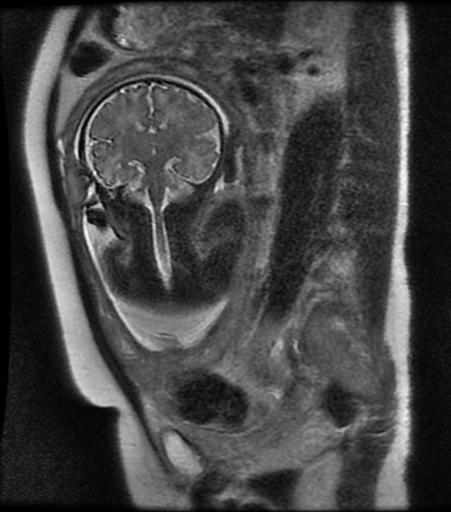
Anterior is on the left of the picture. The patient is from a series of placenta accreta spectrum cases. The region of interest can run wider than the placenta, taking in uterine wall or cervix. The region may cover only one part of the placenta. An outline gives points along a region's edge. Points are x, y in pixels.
MRI of the pelvis in pregnancy, sagittal plane, single-shot TSE.
Measurements: The placenta accreta region of interest fills about 3% of the picture.
Position of the placenta accreta region of interest: outline (69, 158) (78, 166) (84, 182) (80, 225) (94, 273) (107, 302) (138, 346) (149, 352) (201, 348) (211, 338) (236, 292) (244, 291) (236, 332) (203, 367) (174, 373) (153, 388) (139, 382) (121, 364) (101, 329) (67, 212) (58, 162).